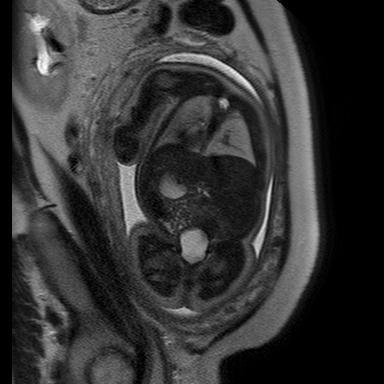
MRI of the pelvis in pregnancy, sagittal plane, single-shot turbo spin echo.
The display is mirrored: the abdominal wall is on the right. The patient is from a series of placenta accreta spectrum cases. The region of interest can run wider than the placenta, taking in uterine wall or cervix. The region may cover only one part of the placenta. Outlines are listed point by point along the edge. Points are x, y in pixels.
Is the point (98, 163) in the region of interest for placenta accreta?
Yes, it lies within the region.
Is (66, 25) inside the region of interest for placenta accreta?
No, it is outside.
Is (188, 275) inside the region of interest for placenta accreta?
No.
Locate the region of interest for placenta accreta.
Region of interest for placenta accreta: outline 162,41 139,48 115,63 83,121 81,154 100,219 133,299 148,313 166,320 139,289 129,266 116,169 110,149 113,121 137,75 156,59 175,51.